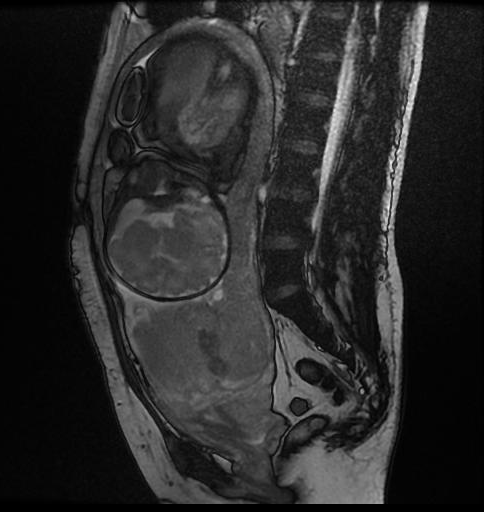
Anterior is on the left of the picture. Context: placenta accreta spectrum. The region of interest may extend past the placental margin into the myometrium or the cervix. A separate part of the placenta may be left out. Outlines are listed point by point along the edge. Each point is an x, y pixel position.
Sagittal MRI of a pregnant patient, BTFE (balanced gradient echo).
Placental region of interest: outline 265,127 271,130 258,190 256,256 273,333 270,407 280,420 268,450 244,460 207,448 163,419 126,329 152,307 220,303 233,244 229,191 249,141.
From top to bottom the region covers roughly 65% of the picture.